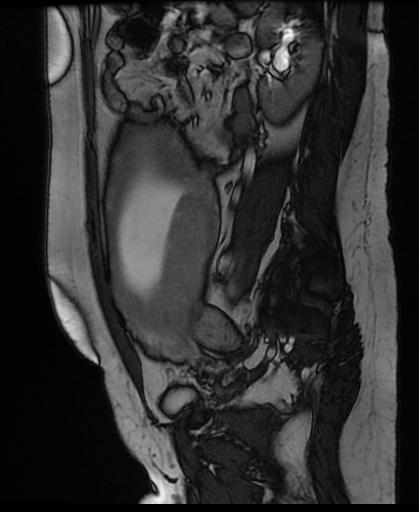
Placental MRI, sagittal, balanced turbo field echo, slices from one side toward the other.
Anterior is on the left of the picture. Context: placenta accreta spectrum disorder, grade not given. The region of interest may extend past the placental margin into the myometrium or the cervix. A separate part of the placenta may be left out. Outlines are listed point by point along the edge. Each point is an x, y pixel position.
Image 1: placental region of interest, outline 211,184 220,216 201,310 183,356 173,361 159,358 145,350 126,326 109,284 107,234 112,236 126,289 149,307 162,283 166,246 185,194.
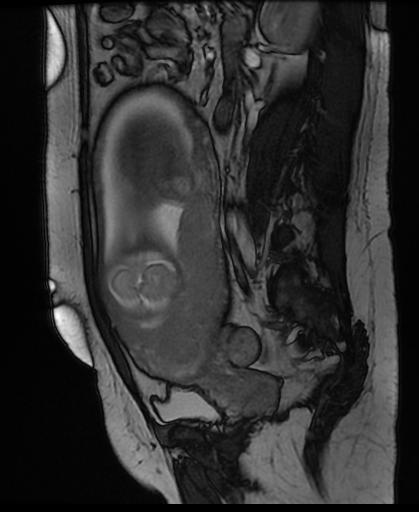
Image 2: region of interest, outline 201,186 216,207 229,277 228,311 218,343 202,371 192,381 167,381 134,362 105,318 100,292 101,287 114,313 131,325 152,328 166,322 187,293 179,236 182,215.
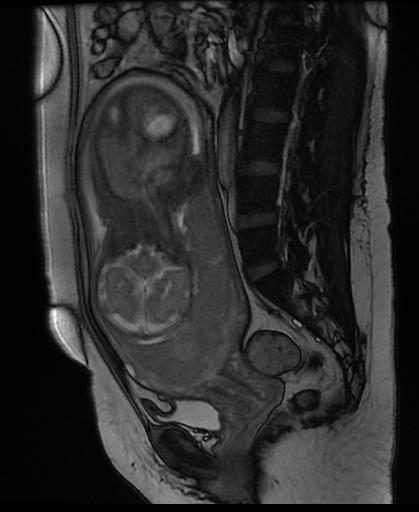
Image 3: region of interest, outline 215,187 250,313 241,339 242,357 252,370 282,381 281,396 266,419 253,426 223,415 213,401 150,389 127,368 104,333 149,347 187,325 199,291 199,259 187,220 189,204.
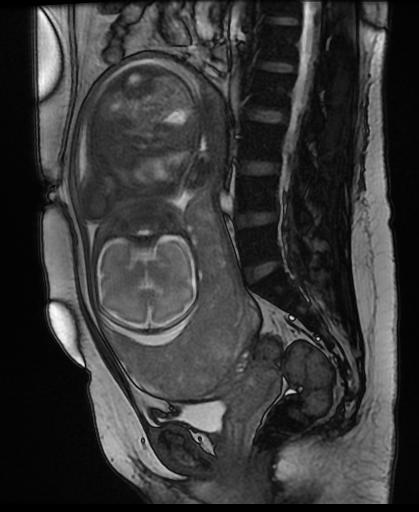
Image 4: region of interest, outline 209,185 217,190 245,282 260,310 249,357 264,371 275,370 282,377 278,394 252,421 240,420 221,398 175,400 142,390 129,379 101,333 101,323 143,345 163,346 179,336 198,313 202,286 199,256 186,210.
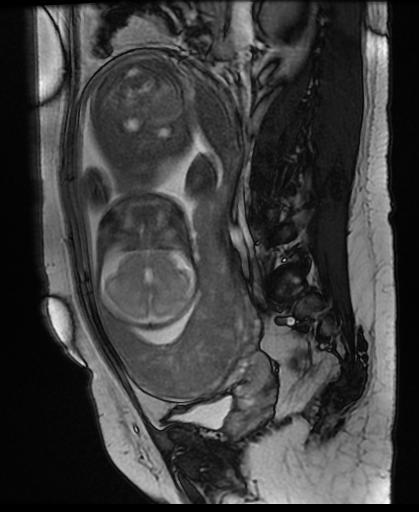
Image 5: region of interest, outline 226,186 227,234 260,322 257,349 246,373 207,397 151,395 136,385 109,344 95,300 105,316 141,341 156,346 178,338 203,295 195,217 201,202.
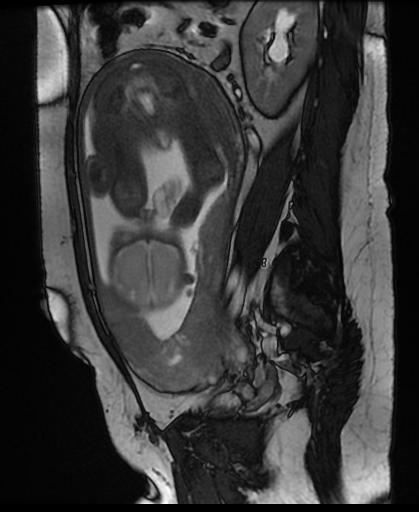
Image 6: region of interest, outline 233,193 224,279 225,310 235,336 231,360 219,377 193,393 156,389 133,374 119,350 102,312 94,277 117,292 158,339 168,341 178,333 196,298 200,233 207,215 220,197.
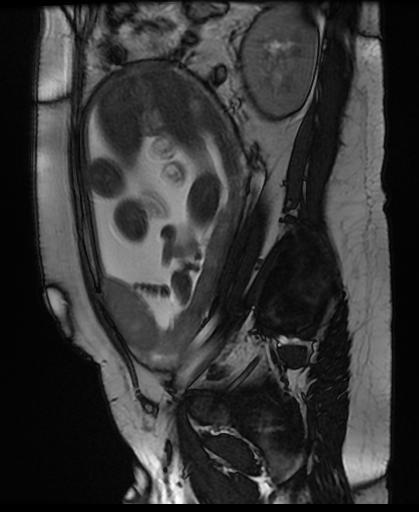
Image 7: region of interest, outline 235,194 243,195 241,221 209,314 194,332 187,346 185,362 175,370 143,365 107,314 101,296 103,279 116,279 134,291 148,309 155,327 169,332 179,323 192,301 221,217.
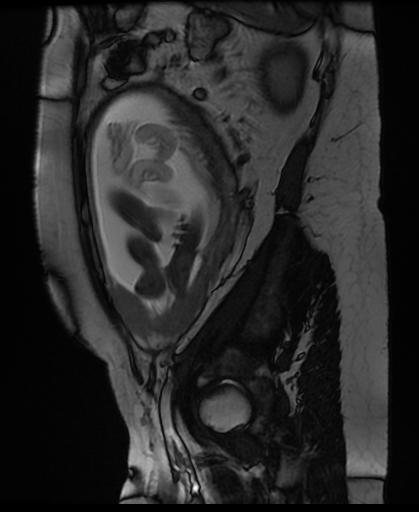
Image 8: region of interest, outline 231,209 236,213 233,248 216,272 198,316 173,344 160,349 141,347 121,321 111,290 117,284 132,295 152,322 168,313 197,279 209,241 225,224 225,211.